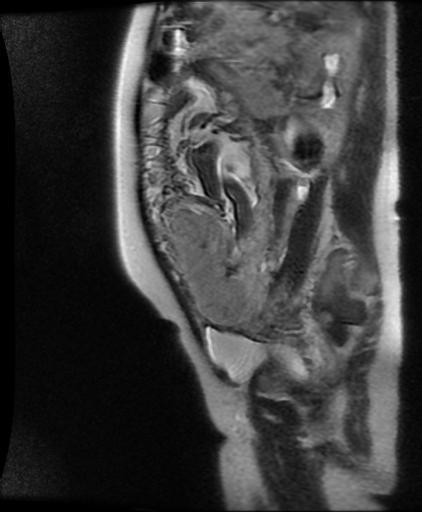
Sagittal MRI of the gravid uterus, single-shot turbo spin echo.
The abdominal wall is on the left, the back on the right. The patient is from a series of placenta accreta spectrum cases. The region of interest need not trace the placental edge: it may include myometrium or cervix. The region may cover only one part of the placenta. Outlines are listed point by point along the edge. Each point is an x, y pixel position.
Position of the placenta accreta region of interest: outline (257, 133) (270, 160) (273, 185) (274, 276) (263, 329) (250, 338) (210, 325) (187, 296) (156, 246) (148, 224) (148, 196) (157, 181) (166, 181) (207, 203) (227, 229) (230, 270) (241, 275) (243, 241) (261, 198) (254, 161).
- The region fills about 6% of the picture.
- From top to bottom the region covers roughly 40% of the picture.